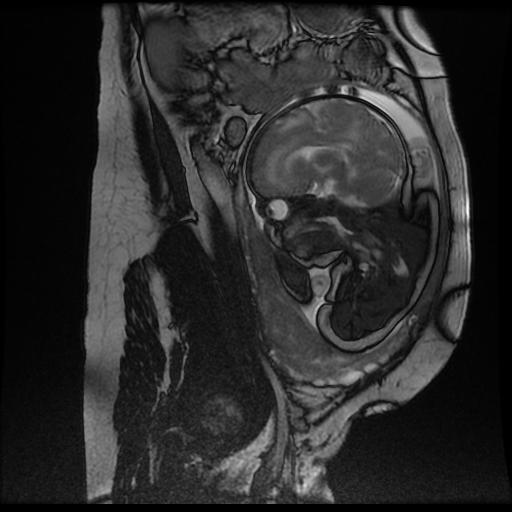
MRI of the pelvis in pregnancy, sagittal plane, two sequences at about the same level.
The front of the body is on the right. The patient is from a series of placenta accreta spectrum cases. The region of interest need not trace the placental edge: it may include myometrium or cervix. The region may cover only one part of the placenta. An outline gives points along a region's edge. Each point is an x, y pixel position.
Image 1, balanced turbo field echo: region of interest for placenta accreta, outline 233,200 261,339 281,375 313,387 353,383 403,349 414,330 412,313 367,352 350,355 324,343 280,283 271,250 254,217 245,204.
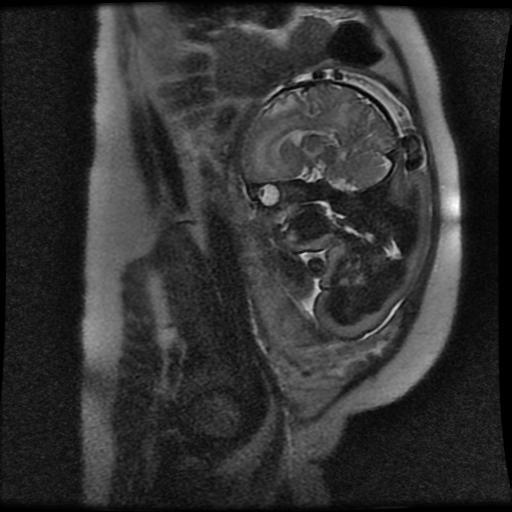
Image 2, single-shot turbo spin echo (ssh-TSE): region of interest, outline 235,175 229,177 232,224 263,354 286,391 315,395 339,389 370,369 390,342 404,305 393,322 368,342 340,346 321,333 303,306 282,288.